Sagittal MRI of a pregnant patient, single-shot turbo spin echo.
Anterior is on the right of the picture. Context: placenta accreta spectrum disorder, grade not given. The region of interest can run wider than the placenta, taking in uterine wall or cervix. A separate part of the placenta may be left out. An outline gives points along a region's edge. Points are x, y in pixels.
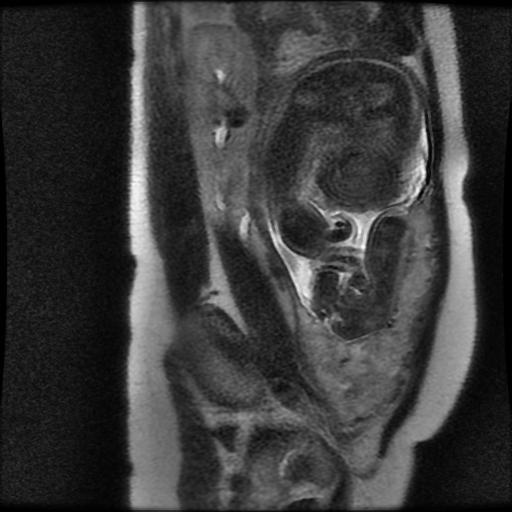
At its thickest the placenta accreta region of interest measures about 30% of its long extent.
{"placenta accreta region of interest": "outline (433, 193) (408, 225) (389, 323) (361, 338) (336, 338) (295, 299) (302, 350) (339, 423) (384, 416) (400, 387) (434, 275)"}